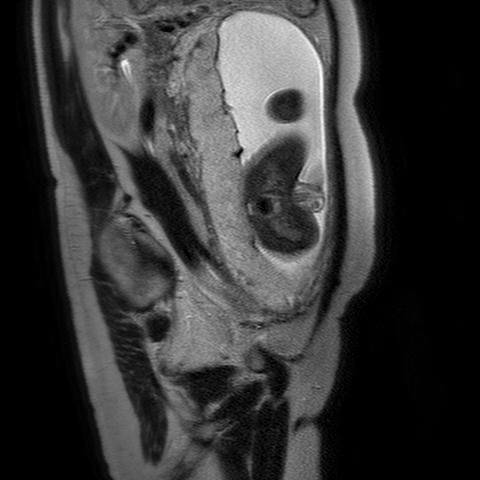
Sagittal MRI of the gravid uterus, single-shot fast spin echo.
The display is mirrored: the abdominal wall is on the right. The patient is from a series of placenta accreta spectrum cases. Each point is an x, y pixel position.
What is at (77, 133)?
Paraspinal muscle.
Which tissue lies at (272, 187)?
Fetal trunk.
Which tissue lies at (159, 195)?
Iliopsoas muscle.
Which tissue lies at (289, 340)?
Pubic bone.
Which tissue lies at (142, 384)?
Gluteal muscle.